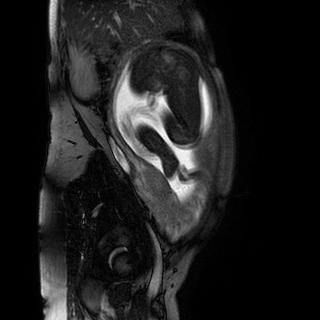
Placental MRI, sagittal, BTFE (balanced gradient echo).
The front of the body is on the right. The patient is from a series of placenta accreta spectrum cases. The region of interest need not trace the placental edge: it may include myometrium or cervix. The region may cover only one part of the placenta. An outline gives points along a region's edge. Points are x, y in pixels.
The placental region of interest is at most about 40% as thick as it is long. It spans about 25% of the picture's height.
Position of the placental region of interest: outline (140, 162) (130, 163) (134, 189) (161, 238) (172, 243) (197, 225) (204, 211) (201, 187) (193, 198) (180, 202) (160, 171).